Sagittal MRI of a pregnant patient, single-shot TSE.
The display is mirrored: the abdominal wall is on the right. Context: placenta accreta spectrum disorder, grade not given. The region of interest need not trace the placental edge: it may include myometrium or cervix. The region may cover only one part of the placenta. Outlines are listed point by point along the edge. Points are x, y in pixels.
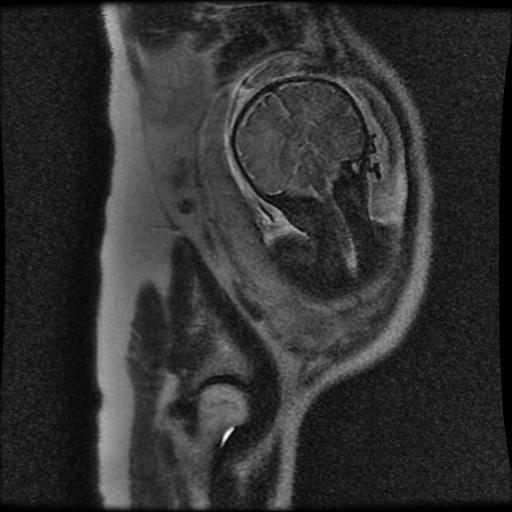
The placental region of interest fills about 4% of the picture. From top to bottom the region covers roughly 50% of the picture.
Placental region of interest: outline (229, 84) (202, 119) (198, 155) (205, 207) (231, 265) (281, 341) (306, 350) (340, 347) (372, 328) (395, 287) (394, 275) (377, 297) (347, 309) (332, 311) (296, 302) (278, 277) (225, 169) (222, 128).